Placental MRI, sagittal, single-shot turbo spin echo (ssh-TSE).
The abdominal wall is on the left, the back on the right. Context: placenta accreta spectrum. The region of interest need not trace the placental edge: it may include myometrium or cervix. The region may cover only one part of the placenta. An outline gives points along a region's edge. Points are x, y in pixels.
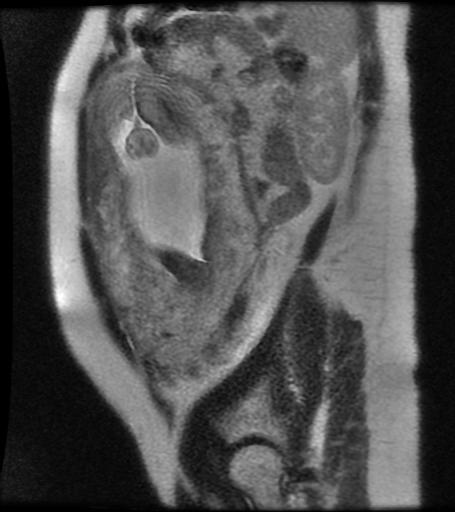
The region of interest for placenta accreta takes up about 9% of the picture's area.
Region of interest for placenta accreta: outline (192, 78) (229, 126) (257, 241) (226, 310) (219, 354) (179, 378) (151, 361) (101, 283) (90, 238) (90, 142) (99, 132) (117, 160) (125, 215) (150, 261) (174, 284) (205, 291) (212, 274) (205, 239) (213, 198) (206, 147) (181, 97).